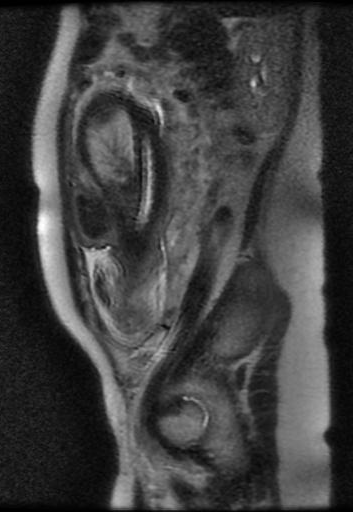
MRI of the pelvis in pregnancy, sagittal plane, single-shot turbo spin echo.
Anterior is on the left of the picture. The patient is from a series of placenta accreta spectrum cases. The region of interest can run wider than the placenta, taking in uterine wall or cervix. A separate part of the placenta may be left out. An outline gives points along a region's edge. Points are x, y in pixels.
Placenta accreta region of interest: outline 138,76 159,76 188,94 205,128 212,170 198,254 173,320 164,237 173,209 167,102 131,84.
From top to bottom the region covers roughly 50% of the picture.